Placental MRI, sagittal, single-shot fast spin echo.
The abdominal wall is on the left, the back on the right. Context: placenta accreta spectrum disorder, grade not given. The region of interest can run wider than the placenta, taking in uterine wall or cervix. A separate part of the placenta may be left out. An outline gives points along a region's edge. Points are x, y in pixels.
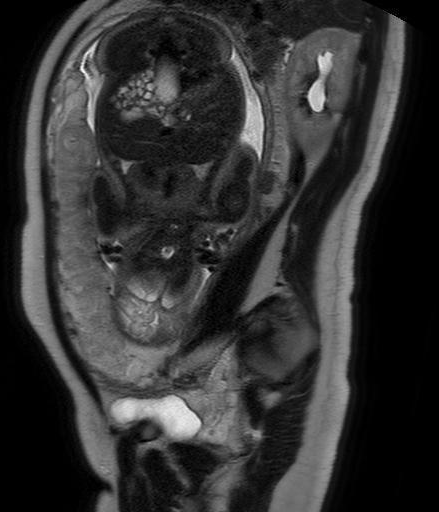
Region of interest for placenta accreta: outline 74,66 83,75 83,115 96,159 89,187 89,220 95,232 95,253 111,278 106,300 113,321 123,338 139,346 161,348 178,341 163,377 144,390 131,390 92,372 73,348 61,316 44,144 50,115.
From top to bottom the region covers roughly 65% of the picture. It is at most about 15% as thick as it is long.